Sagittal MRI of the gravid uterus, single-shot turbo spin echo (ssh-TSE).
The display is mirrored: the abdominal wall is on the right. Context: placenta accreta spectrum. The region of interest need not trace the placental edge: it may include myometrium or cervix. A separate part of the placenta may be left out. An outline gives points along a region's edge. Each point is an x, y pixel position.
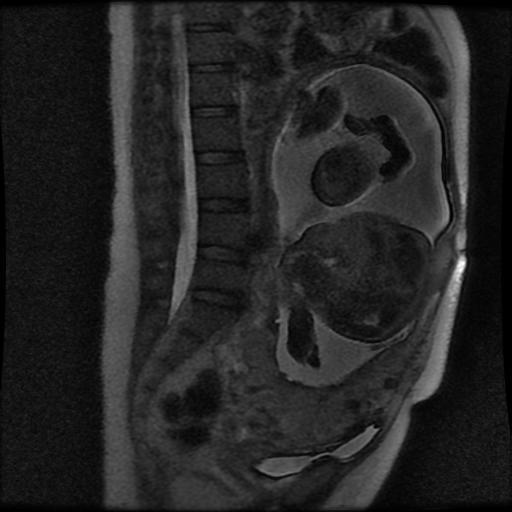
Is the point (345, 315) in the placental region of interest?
No, it is outside.
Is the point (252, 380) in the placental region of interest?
Yes.
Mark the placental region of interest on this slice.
Placental region of interest: outline 267,200 259,217 259,253 253,275 217,354 224,406 221,444 233,460 255,460 273,452 324,451 346,442 380,416 409,372 446,280 447,232 437,239 428,287 411,330 359,369 337,379 319,386 292,380 278,364 272,274 275,239.